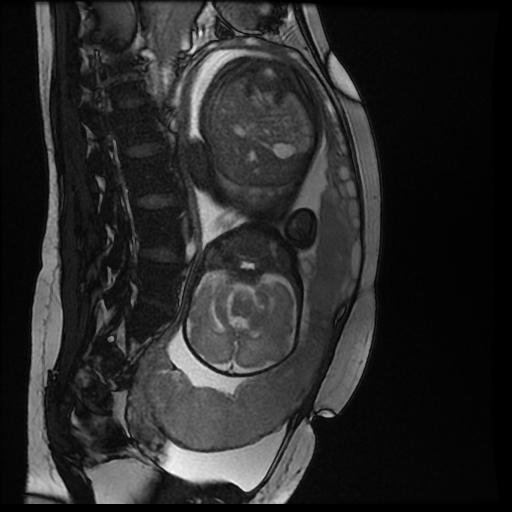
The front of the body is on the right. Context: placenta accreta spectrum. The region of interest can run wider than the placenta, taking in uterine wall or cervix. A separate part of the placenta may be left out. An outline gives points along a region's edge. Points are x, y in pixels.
Placental MRI, sagittal, balanced SSFP.
Position of the region of interest for placenta accreta: outline (322, 195) (318, 272) (310, 291) (308, 329) (302, 345) (284, 364) (243, 381) (227, 395) (213, 387) (192, 386) (156, 344) (140, 363) (129, 396) (125, 416) (132, 436) (160, 447) (164, 440) (159, 427) (183, 446) (221, 449) (278, 429) (297, 409) (321, 368) (332, 326) (346, 311) (361, 257) (353, 222) (336, 201).
- The region takes up about 7% of the picture's area.